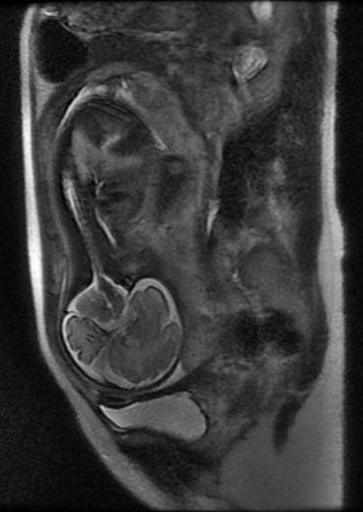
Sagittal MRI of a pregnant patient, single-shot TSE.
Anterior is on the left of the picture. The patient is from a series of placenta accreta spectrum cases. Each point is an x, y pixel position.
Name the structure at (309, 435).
Subcutaneous fat.
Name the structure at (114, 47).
Maternal bowel.
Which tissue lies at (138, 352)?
Fetal brain.
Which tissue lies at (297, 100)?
Paraspinal muscle.
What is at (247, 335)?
Rectum or sigmoid colon.